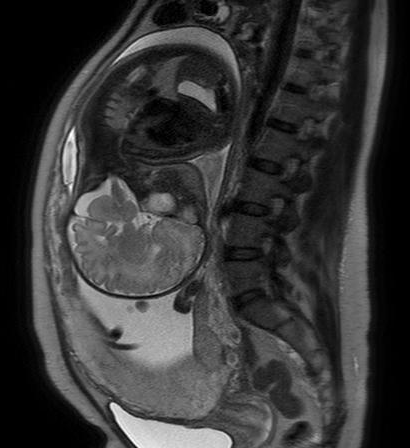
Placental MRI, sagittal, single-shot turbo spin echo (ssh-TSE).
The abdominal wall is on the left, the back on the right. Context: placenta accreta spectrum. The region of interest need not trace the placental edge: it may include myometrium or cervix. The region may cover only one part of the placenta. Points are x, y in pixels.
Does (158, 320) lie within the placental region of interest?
No, it is outside.
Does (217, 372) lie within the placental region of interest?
Yes.